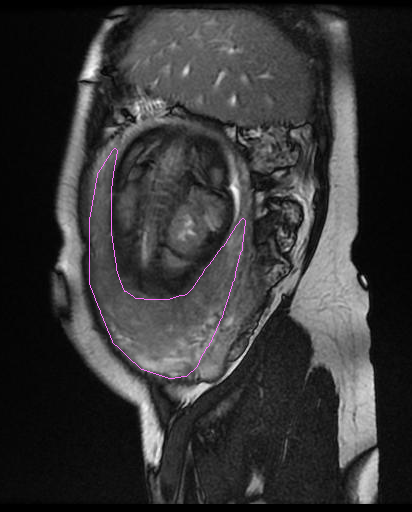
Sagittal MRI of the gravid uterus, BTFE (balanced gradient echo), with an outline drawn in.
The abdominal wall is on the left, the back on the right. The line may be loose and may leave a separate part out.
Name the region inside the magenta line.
The placenta accreta region of interest. It fills about 5% of the picture. It spans about 45% of the picture's height.